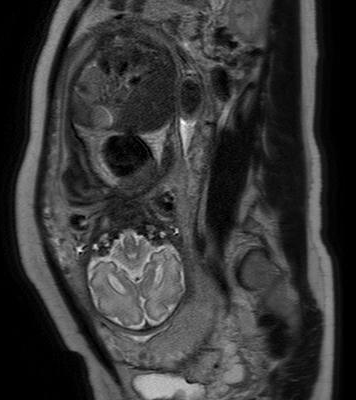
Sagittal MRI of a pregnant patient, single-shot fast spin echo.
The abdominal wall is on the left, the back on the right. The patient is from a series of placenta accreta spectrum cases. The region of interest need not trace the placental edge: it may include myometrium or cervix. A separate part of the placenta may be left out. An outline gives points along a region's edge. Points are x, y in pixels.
Position of the region of interest for placenta accreta: outline 200,145 204,145 207,150 193,234 201,268 212,287 213,321 194,357 177,369 170,373 137,369 114,358 97,335 57,263 39,214 44,190 53,175 67,214 70,236 93,319 122,340 140,345 155,333 168,329 179,315 190,291 188,254 177,195 183,187 189,155.
- The region takes up about 6% of the picture's area.